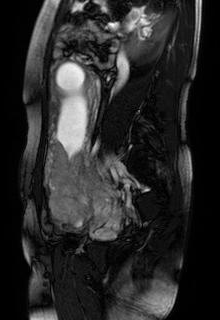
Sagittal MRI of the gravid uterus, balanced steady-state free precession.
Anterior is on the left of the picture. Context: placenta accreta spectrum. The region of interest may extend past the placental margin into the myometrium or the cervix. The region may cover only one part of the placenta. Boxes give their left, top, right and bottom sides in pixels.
The region of interest for placenta accreta fills about 7% of the picture. At its thickest the region measures about 60% of its long extent.
Region of interest for placenta accreta: box left=44, top=135, right=111, bottom=234.